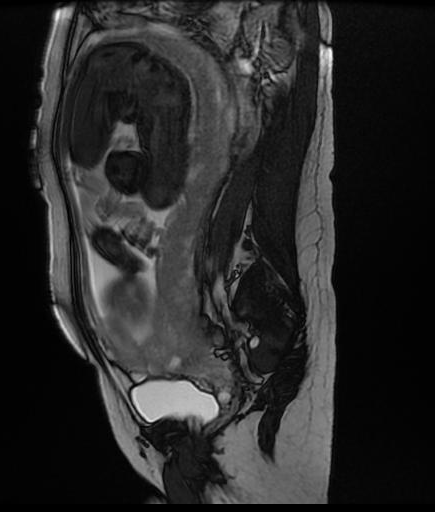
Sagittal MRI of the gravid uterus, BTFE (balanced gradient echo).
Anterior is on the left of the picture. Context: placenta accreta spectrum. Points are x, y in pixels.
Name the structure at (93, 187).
Amniotic fluid.
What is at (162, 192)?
Fetal limb.
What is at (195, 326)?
Placenta.
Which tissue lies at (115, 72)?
Fetal trunk.